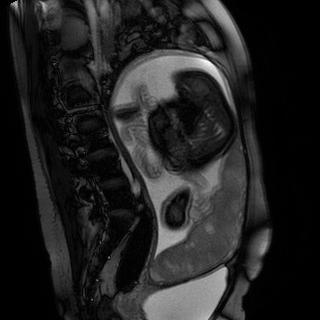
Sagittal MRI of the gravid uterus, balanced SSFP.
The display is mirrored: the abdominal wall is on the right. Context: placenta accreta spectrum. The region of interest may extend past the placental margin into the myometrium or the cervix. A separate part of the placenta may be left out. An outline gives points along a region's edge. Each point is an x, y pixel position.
At its thickest the placenta accreta region of interest measures about 30% of its long extent. It fills about 6% of the picture.
Position of the placenta accreta region of interest: outline 238,140 227,158 214,212 194,223 188,241 166,248 149,264 153,282 180,283 233,257 243,234 246,193 246,167.